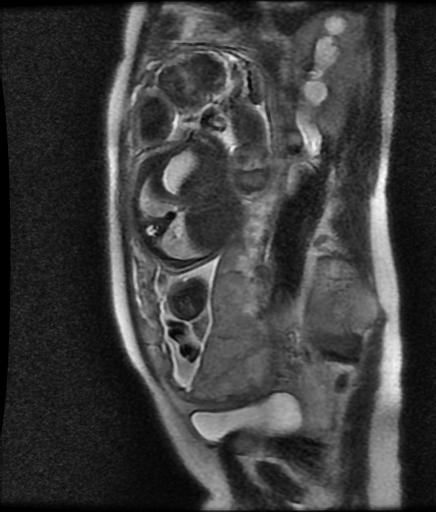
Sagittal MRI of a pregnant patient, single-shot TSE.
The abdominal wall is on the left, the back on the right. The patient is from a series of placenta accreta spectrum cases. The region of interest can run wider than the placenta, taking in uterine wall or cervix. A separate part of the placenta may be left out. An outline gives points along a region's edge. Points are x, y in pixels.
The region of interest for placenta accreta fills about 5% of the picture.
Region of interest for placenta accreta: outline 277,204 266,261 272,380 255,398 229,401 194,397 188,394 215,327 212,308 220,261 247,222.